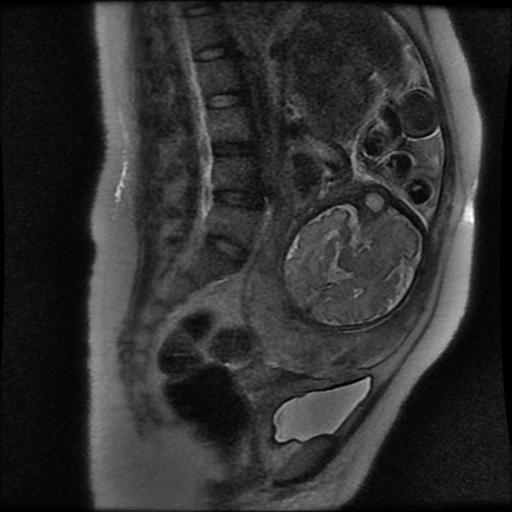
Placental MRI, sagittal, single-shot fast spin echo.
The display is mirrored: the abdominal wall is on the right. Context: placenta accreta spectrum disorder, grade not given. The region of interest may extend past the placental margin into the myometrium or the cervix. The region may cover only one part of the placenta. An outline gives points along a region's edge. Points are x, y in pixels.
Position of the placenta accreta region of interest: outline 280,209 242,291 257,334 259,358 237,371 235,379 245,397 260,409 352,375 408,335 420,313 442,245 433,222 433,242 411,295 382,323 349,334 300,328 285,314 272,271 287,221.
Measurements: From top to bottom the region covers roughly 40% of the picture.